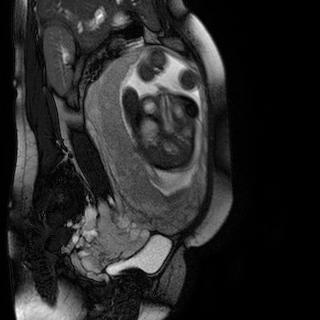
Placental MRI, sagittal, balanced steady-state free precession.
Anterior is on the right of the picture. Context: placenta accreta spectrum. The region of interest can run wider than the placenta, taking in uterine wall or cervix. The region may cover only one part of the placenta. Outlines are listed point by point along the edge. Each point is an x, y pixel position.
From top to bottom the placenta accreta region of interest covers roughly 65% of the picture. It is at most about 25% as thick as it is long.
Position of the placenta accreta region of interest: outline (138, 49) (122, 53) (101, 70) (86, 87) (83, 105) (84, 125) (114, 195) (114, 204) (98, 224) (98, 239) (105, 255) (123, 260) (144, 246) (154, 233) (169, 234) (187, 224) (201, 207) (207, 184) (204, 163) (190, 186) (163, 197) (141, 171) (129, 144) (118, 98) (123, 74) (134, 62).